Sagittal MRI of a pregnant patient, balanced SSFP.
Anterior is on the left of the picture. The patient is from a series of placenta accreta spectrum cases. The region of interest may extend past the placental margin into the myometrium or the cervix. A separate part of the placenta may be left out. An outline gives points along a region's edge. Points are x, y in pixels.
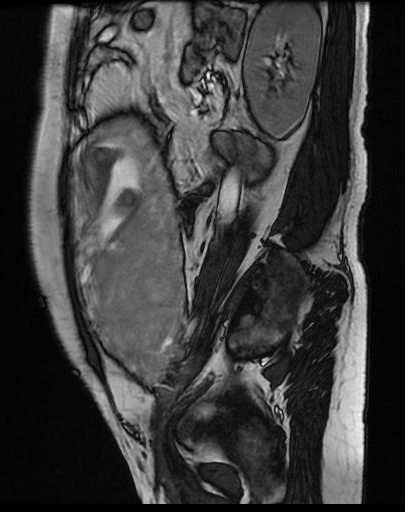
Position of the region of interest for placenta accreta: outline (168, 181) (182, 240) (186, 312) (169, 365) (146, 387) (98, 340) (87, 292) (104, 249).
The region spans about 40% of the picture's height. It takes up about 7% of the picture's area.